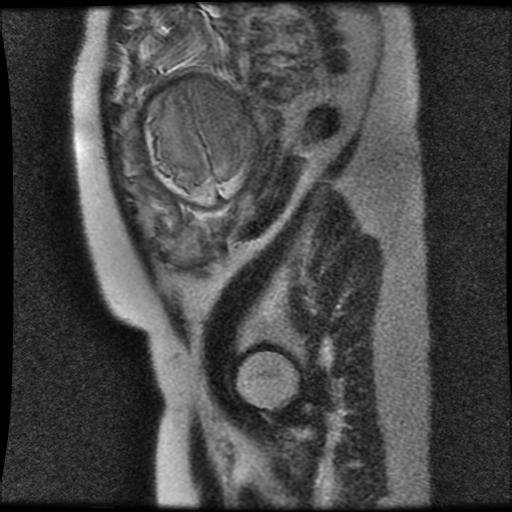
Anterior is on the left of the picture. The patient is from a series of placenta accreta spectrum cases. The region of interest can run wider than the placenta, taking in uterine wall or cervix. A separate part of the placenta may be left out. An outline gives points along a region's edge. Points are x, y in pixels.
Sagittal MRI of a pregnant patient, single-shot TSE.
Measurements: The placenta accreta region of interest fills about 3% of the picture. At its thickest the region measures about 30% of its long extent.
Position of the placenta accreta region of interest: outline (131, 109) (141, 168) (164, 194) (181, 204) (193, 217) (205, 220) (223, 219) (236, 202) (239, 203) (241, 210) (228, 240) (215, 257) (199, 267) (188, 267) (166, 258) (141, 237) (137, 228) (117, 163).